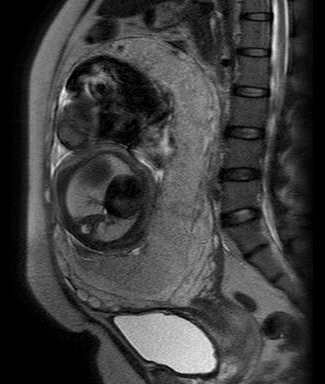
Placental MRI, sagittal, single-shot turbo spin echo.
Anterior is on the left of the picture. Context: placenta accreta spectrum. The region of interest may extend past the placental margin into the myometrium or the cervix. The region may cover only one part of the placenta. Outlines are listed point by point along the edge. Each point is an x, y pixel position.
The placental region of interest fills about 19% of the picture.
Position of the placental region of interest: outline 117,37 144,37 181,51 201,63 213,86 218,153 208,191 222,264 216,284 225,300 245,308 256,321 259,347 254,360 231,358 196,322 167,311 100,311 63,280 51,242 52,216 78,248 134,254 143,248 175,154 170,91 131,60 107,50 103,45.